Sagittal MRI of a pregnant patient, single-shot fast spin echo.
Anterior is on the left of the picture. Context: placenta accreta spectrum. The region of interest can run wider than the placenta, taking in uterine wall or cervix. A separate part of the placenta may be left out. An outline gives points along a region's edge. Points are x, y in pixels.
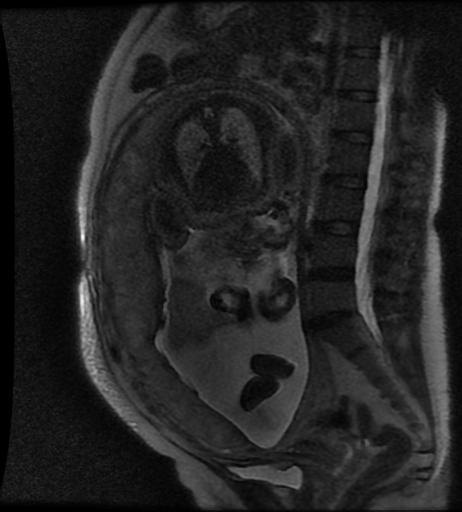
Placental region of interest: outline 131,147 136,147 147,177 147,207 164,262 164,291 153,348 203,403 254,446 271,446 292,426 297,412 308,426 325,427 339,435 343,449 332,467 298,459 234,458 205,450 161,419 123,372 107,340 97,303 97,255 105,180 120,154.
The region is at most about 20% as thick as it is long. It takes up about 8% of the picture's area.